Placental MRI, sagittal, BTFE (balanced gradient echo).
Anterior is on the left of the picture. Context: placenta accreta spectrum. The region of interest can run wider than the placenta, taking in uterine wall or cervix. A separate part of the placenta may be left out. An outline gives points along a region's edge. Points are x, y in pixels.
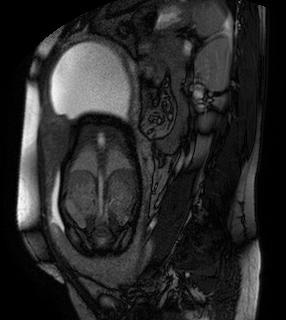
Region of interest for placenta accreta: outline (147, 204) (145, 252) (141, 265) (131, 281) (118, 286) (110, 287) (72, 272) (48, 234) (50, 224) (59, 229) (64, 239) (79, 255) (92, 259) (116, 257) (130, 249) (143, 207).
The region takes up about 3% of the picture's area.